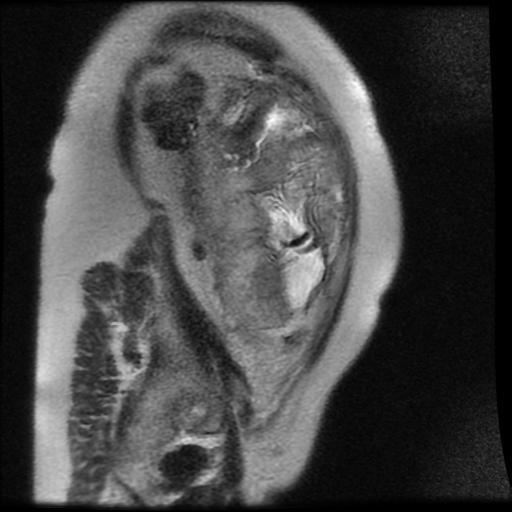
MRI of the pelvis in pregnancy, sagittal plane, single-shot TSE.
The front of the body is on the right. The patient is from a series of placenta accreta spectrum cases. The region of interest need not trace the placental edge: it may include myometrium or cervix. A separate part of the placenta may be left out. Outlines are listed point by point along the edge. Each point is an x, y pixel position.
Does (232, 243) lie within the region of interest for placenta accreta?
Yes, it is inside.
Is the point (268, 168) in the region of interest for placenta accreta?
No.
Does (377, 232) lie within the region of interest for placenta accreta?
No, it is outside.
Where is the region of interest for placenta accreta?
Region of interest for placenta accreta: outline 202,126 193,162 214,280 235,328 280,326 310,303 342,246 348,211 343,167 330,148 320,168 320,190 314,197 315,216 328,251 325,271 304,306 292,311 285,301 280,267 265,249 260,212 251,206 249,194 237,191.